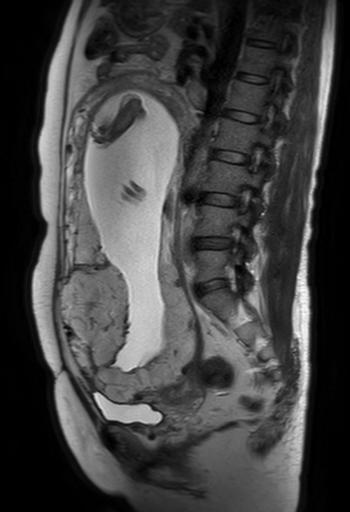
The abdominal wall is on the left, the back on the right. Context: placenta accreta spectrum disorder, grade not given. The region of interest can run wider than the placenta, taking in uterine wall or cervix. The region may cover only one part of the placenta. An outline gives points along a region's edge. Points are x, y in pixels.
Sagittal MRI of a pregnant patient, single-shot TSE.
Placenta accreta region of interest: outline 78,186 84,187 85,207 98,232 101,250 117,268 125,295 126,337 108,368 132,372 153,363 163,351 166,309 159,259 165,235 176,252 201,341 195,374 201,386 201,403 186,413 166,413 148,402 111,400 87,379 67,344 60,286 65,215.
From top to bottom the region covers roughly 45% of the picture.